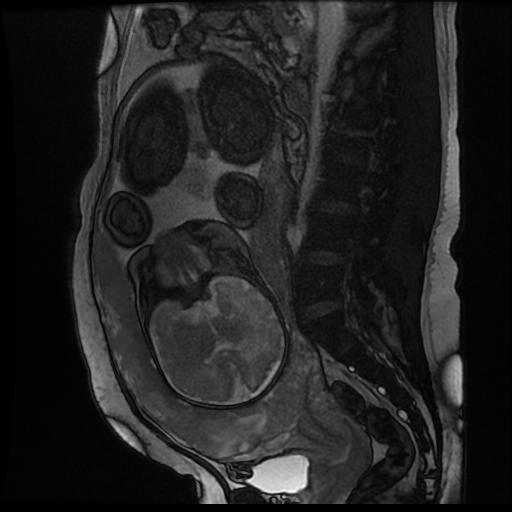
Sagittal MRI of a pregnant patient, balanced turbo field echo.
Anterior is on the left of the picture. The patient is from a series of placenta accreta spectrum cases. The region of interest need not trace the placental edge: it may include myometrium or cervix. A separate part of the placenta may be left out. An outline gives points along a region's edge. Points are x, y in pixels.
{"region of interest for placenta accreta": "outline 279,128 293,190 283,236 295,315 358,437 350,449 335,458 274,455 234,462 182,444 163,431 135,398 117,361 93,279 94,242 103,234 116,250 144,352 175,400 193,409 234,409 273,395 287,366 291,323 258,263 252,230 262,209 267,163"}
From top to bottom the region covers roughly 65% of the picture.